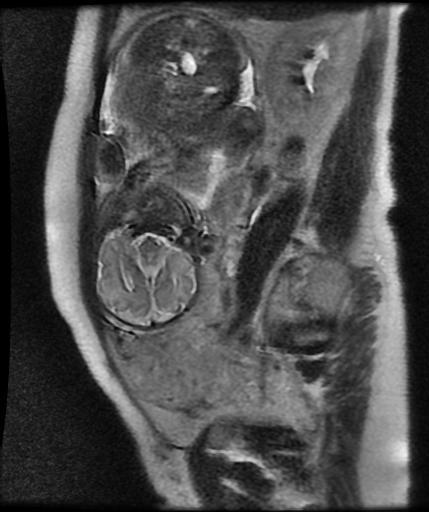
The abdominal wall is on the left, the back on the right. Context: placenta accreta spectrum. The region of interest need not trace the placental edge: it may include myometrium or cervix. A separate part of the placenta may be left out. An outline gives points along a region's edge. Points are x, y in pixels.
Sagittal MRI of a pregnant patient, two sequences at about the same level.
Image 1, single-shot turbo spin echo (ssh-TSE): region of interest for placenta accreta, outline 243,169 248,179 246,227 233,270 233,307 220,332 240,365 240,382 211,406 156,406 142,399 129,383 113,344 113,329 156,337 174,332 192,318 201,301 210,260 217,252 213,201 223,185.
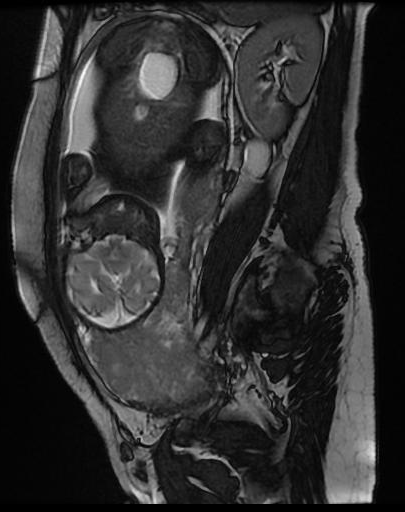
Image 2, balanced SSFP: region of interest, outline 222,171 217,215 192,311 193,331 212,367 213,392 203,403 173,408 123,401 93,370 86,353 86,335 92,329 101,335 125,332 154,314 168,292 177,254 179,203 206,177.